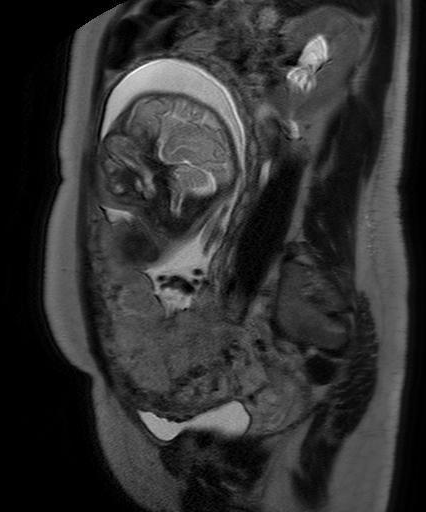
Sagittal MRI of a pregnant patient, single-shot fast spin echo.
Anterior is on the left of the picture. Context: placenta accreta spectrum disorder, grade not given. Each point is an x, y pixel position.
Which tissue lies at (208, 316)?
Placenta.
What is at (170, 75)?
Amniotic fluid.
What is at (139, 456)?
Subcutaneous fat.
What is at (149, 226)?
Fetal face or neck.
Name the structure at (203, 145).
Fetal brain.